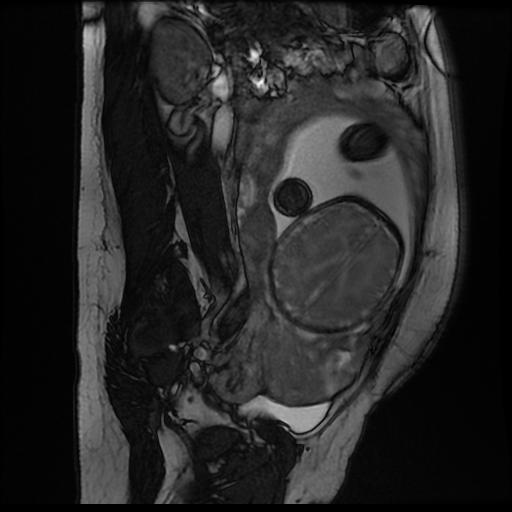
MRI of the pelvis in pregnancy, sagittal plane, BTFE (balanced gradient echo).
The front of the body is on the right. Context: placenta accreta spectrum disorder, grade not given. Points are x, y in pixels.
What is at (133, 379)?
Gluteal muscle.
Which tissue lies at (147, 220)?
Paraspinal muscle.
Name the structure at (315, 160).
Amniotic fluid.
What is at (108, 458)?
Subcutaneous fat.
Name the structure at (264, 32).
Maternal bowel.